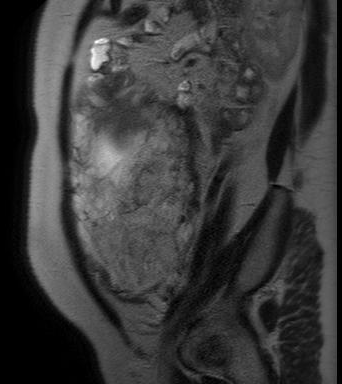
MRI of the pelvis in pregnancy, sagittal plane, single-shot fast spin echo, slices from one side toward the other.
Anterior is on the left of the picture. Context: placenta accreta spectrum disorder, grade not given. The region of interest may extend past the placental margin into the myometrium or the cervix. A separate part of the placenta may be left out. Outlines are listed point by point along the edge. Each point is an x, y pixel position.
Image 1: placenta accreta region of interest, outline 165,100 190,112 196,214 176,285 136,301 114,294 86,259 76,237 74,202 80,177 104,175 144,147.
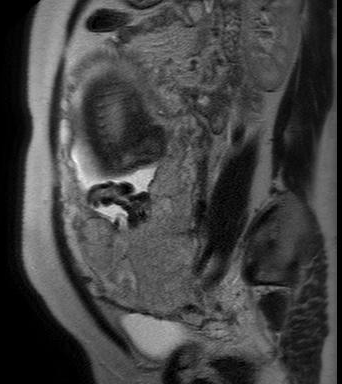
Image 2: region of interest, outline 134,53 145,65 162,70 206,138 191,225 196,249 193,273 202,289 199,315 192,321 141,314 91,293 67,246 60,158 64,143 86,212 117,234 140,228 150,211 150,184 173,135 153,90 136,68.
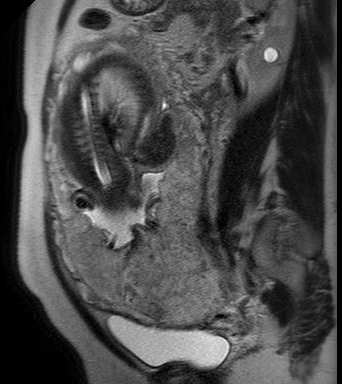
Image 3: region of interest, outline 194,116 207,145 195,232 225,279 220,305 207,321 190,328 150,324 86,303 68,283 53,247 49,145 60,188 76,214 103,234 109,247 122,250 161,222 160,182 179,154.
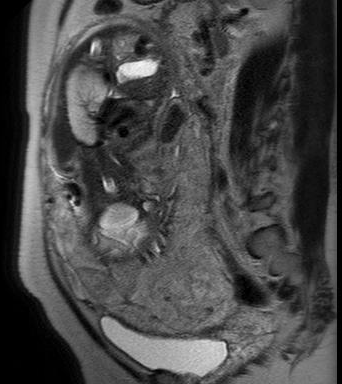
Image 4: region of interest, outline 194,112 205,121 210,141 211,222 217,250 238,304 266,309 270,329 261,342 158,336 126,326 71,291 54,253 41,146 89,255 102,266 132,270 153,261 167,245 178,149.
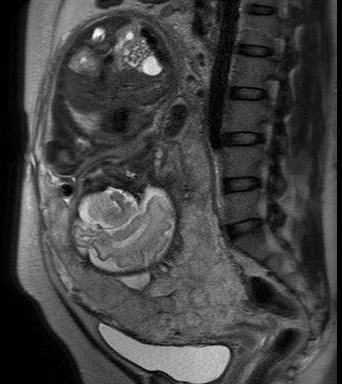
Image 5: region of interest, outline 200,113 227,256 237,268 245,306 271,319 276,328 257,349 156,343 127,335 80,305 61,283 48,247 39,200 41,160 63,203 63,238 75,261 101,279 142,293 150,276 182,249 182,208 165,153.
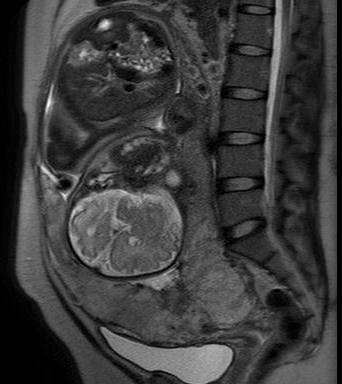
Image 6: region of interest, outline 207,118 203,133 217,228 225,249 246,267 256,304 272,323 271,334 257,343 179,345 147,340 123,324 99,321 69,290 48,253 39,166 62,197 59,222 64,249 81,270 103,282 154,290 176,282 193,190 185,164 185,139.
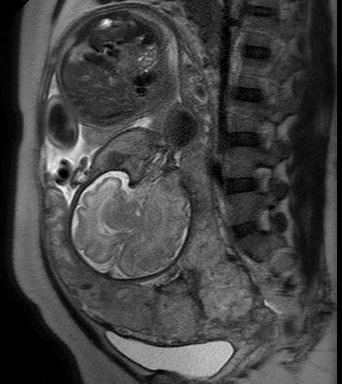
Image 7: region of interest, outline 210,131 207,163 212,191 229,243 273,315 270,330 253,344 235,349 227,340 172,346 120,334 72,302 44,235 45,190 52,187 62,195 65,244 84,270 105,281 149,289 168,285 179,270 192,226 192,200 182,161 201,134.
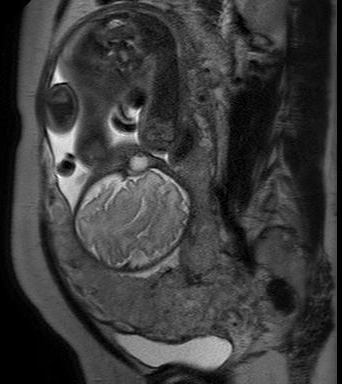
Image 8: region of interest, outline 213,124 215,169 210,179 210,193 222,231 241,267 255,277 256,294 249,313 227,332 179,341 148,338 102,321 82,303 56,256 46,196 48,167 69,211 71,230 79,251 97,268 113,276 145,278 155,270 161,272 168,267 174,270 182,263 182,247 195,219 196,197 182,172 173,166 202,141.
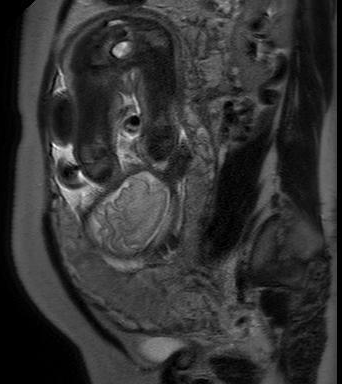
Image 9: region of interest, outline 203,149 213,151 215,174 203,207 198,259 210,275 216,297 216,329 176,337 134,331 72,276 49,207 52,192 72,213 92,253 111,270 131,275 171,266 181,241 190,167.
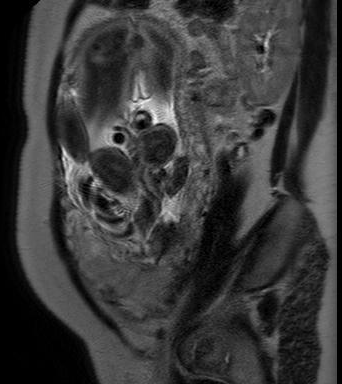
Image 10: region of interest, outline 210,154 209,193 178,303 159,321 137,319 115,308 92,286 70,248 67,208 78,207 83,219 98,228 120,255 155,262 174,245 188,191.
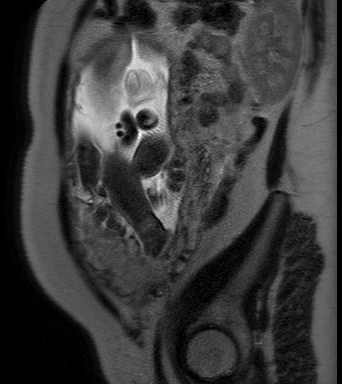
Image 11: region of interest, outline 199,160 208,181 196,241 186,262 154,297 136,299 117,291 85,257 72,225 73,198 88,203 107,227 131,236 142,255 158,256 173,245.
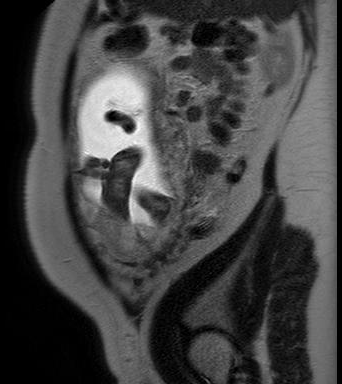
Image 12: region of interest, outline 158,87 170,101 189,157 184,218 169,251 155,266 136,274 115,271 85,229 79,189 110,217 124,222 160,229 171,220 175,210 171,166 155,126.